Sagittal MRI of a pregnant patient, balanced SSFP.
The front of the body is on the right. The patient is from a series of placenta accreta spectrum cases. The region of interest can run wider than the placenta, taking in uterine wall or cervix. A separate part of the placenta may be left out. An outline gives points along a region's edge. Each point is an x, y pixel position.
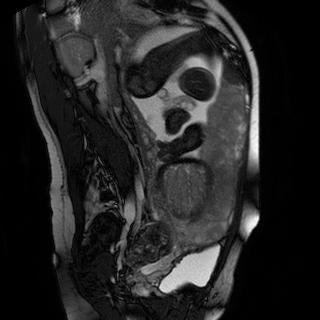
The placenta accreta region of interest spans about 50% of the picture's height.
Position of the placenta accreta region of interest: outline 225,82 208,111 202,155 211,163 215,183 208,208 193,223 173,219 176,238 184,245 202,246 218,240 229,227 236,204 249,90.